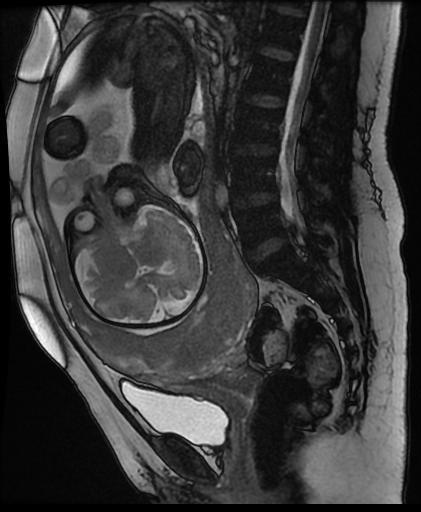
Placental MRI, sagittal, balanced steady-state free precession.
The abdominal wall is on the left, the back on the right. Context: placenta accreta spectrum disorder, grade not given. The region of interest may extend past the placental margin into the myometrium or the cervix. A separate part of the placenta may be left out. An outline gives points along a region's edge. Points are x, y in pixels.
- The placenta accreta region of interest fills about 8% of the picture.
Position of the placenta accreta region of interest: outline (32, 172) (83, 306) (104, 324) (137, 335) (167, 330) (190, 308) (203, 287) (209, 262) (198, 197) (209, 183) (255, 279) (254, 310) (241, 350) (248, 369) (258, 378) (243, 414) (231, 419) (210, 400) (140, 381) (101, 358) (62, 303) (36, 218).